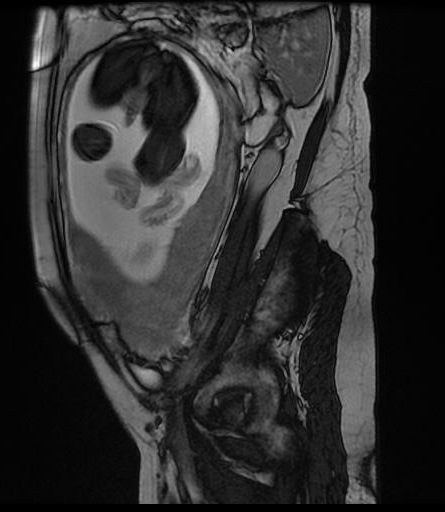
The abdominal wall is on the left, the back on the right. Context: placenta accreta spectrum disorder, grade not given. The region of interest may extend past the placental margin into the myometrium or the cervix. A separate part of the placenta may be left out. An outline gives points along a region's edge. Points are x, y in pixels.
MRI of the pelvis in pregnancy, sagittal plane, balanced turbo field echo.
Position of the placenta accreta region of interest: outline (223, 88) (240, 118) (240, 169) (217, 245) (200, 281) (190, 341) (180, 354) (167, 359) (139, 360) (126, 349) (115, 324) (95, 318) (82, 302) (68, 271) (66, 219) (85, 230) (134, 283) (158, 280) (179, 224) (208, 189) (215, 171).
Measurements: The region takes up about 7% of the picture's area. It spans about 55% of the picture's height.